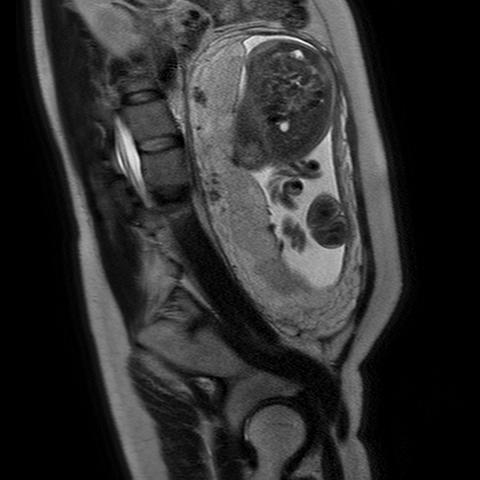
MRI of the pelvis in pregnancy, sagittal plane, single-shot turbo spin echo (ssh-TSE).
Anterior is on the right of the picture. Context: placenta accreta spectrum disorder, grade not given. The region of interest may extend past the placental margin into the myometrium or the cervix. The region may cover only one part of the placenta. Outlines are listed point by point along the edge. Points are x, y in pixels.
From top to bottom the placental region of interest covers roughly 65% of the picture.
Position of the placental region of interest: outline (239, 28) (201, 51) (187, 84) (189, 128) (211, 227) (244, 293) (280, 334) (322, 338) (333, 330) (320, 301) (283, 265) (261, 185) (228, 161) (230, 106) (243, 54).